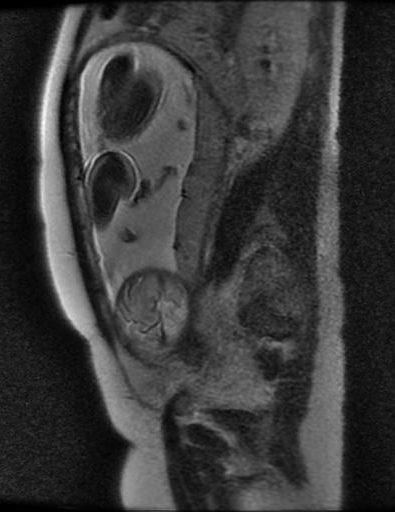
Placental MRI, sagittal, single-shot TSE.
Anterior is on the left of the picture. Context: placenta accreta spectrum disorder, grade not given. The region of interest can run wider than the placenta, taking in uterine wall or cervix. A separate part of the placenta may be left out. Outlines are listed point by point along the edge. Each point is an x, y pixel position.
The placental region of interest fills about 3% of the picture.
Placental region of interest: outline 200,77 215,95 224,118 224,128 221,162 195,291 175,264 175,225 186,177 194,163.